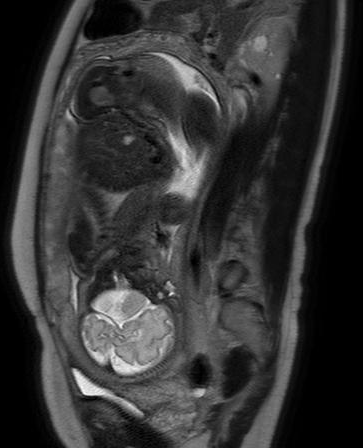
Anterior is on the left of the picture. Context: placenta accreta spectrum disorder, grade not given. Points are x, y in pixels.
MRI of the pelvis in pregnancy, sagittal plane, single-shot turbo spin echo (ssh-TSE).
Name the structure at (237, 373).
Rectum or sigmoid colon.
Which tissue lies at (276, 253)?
Paraspinal muscle.
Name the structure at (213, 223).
Iliopsoas muscle.
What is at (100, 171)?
Fetal trunk.
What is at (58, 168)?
Placenta.